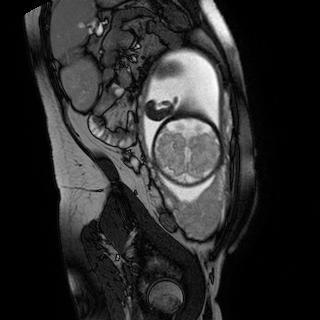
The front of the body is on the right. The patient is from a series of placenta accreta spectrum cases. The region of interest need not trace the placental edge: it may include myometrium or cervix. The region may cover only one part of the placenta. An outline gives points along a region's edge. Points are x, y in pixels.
Placental MRI, sagittal, two sequences at about the same level.
Image 1, balanced SSFP: placenta accreta region of interest, outline 222,167 212,186 191,203 178,199 156,177 166,208 188,239 204,240 220,225 227,198 227,174.
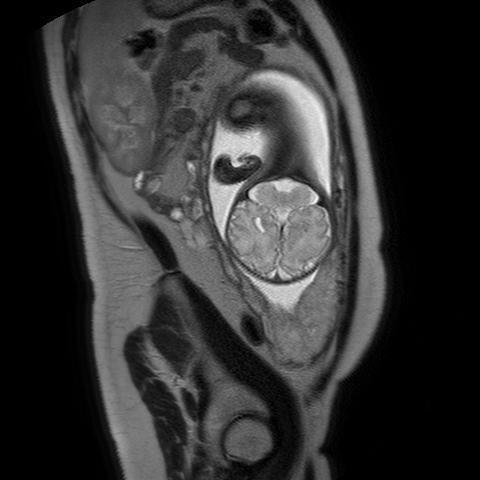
Image 2, single-shot turbo spin echo: region of interest, outline 343,245 334,246 315,281 305,291 295,315 248,298 259,317 273,355 287,366 308,364 319,354 330,334 343,295.